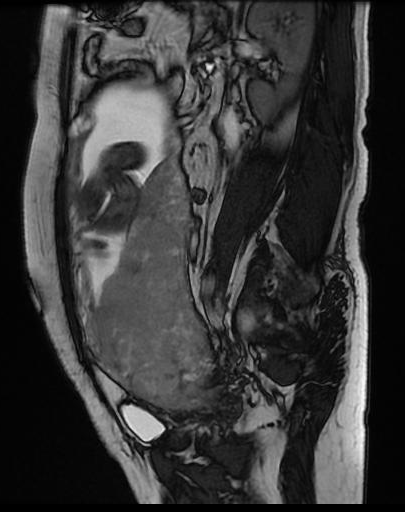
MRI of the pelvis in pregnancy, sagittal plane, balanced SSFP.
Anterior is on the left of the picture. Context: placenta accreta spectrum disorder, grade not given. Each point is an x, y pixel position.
Position of the maternal kidney: (263, 28).
Position of the paraspinal muscle: (331, 48).
Position of the amniotic fluid: (139, 116).
Position of the fetal limb: (114, 173).
Position of the placenta: (151, 212) and (155, 316).
Position of the gluteal muscle: (319, 345).
Position of the subcutaneous fat: (340, 444).
Position of the hip or thigh muscle: (297, 466).